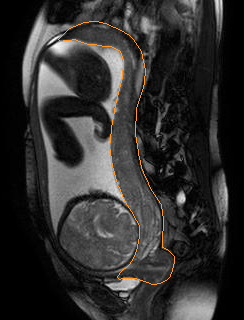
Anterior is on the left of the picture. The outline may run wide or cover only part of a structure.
Sagittal MRI of a pregnant patient, balanced SSFP, with an outline drawn in.
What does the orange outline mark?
The placental region of interest. It takes up about 9% of the picture's area. It is at most about 15% as thick as it is long.